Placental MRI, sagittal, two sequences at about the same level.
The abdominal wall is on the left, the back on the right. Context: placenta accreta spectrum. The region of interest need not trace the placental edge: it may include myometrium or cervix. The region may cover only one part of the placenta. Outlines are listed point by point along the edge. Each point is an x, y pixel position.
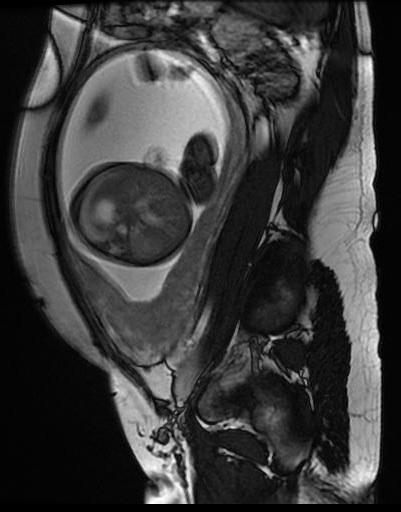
Image 1, balanced SSFP: placental region of interest, outline (235, 99) (247, 116) (245, 165) (221, 236) (210, 246) (206, 282) (189, 337) (157, 364) (134, 363) (122, 353) (84, 291) (70, 244) (127, 297) (151, 299) (188, 245) (203, 211) (213, 203) (219, 178) (230, 162).
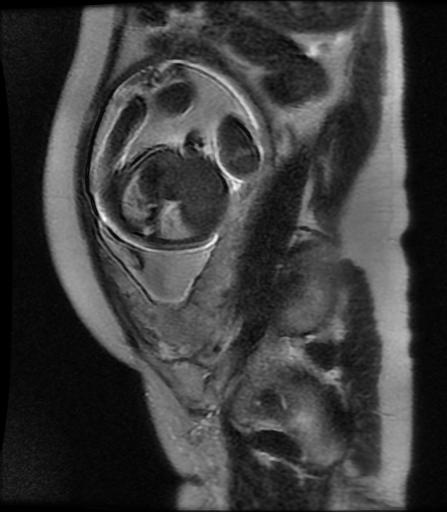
Image 2, single-shot turbo spin echo (ssh-TSE): region of interest, outline (271, 154) (269, 179) (246, 236) (231, 313) (215, 359) (167, 359) (127, 313) (104, 263) (99, 239) (152, 302) (178, 306) (210, 264) (222, 221) (234, 198) (246, 181) (258, 176).